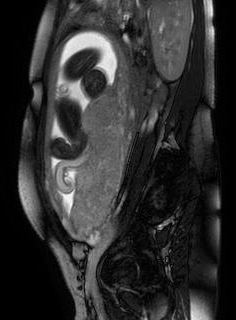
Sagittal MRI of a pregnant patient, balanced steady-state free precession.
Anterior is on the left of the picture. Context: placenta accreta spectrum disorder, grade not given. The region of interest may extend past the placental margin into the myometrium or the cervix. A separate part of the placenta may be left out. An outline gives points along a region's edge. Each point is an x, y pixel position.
The region of interest for placenta accreta spans about 50% of the picture's height.
Position of the region of interest for placenta accreta: outline 113,86 139,101 128,167 111,219 90,238 78,237 67,229 63,219 72,216 79,172 92,159 83,118 89,104.